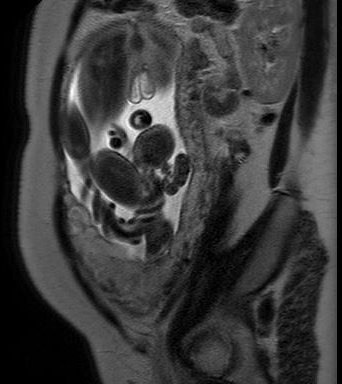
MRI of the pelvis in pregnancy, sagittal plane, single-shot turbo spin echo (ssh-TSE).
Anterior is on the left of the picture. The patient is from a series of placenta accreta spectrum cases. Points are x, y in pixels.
Maternal kidney: (286, 55).
Subcutaneous fat: (314, 163), (42, 176) and (39, 219).
Fetal limb: (122, 187).
Placenta: (104, 265).
Gluteal muscle: (259, 269).
Iliopsoas muscle: (212, 281).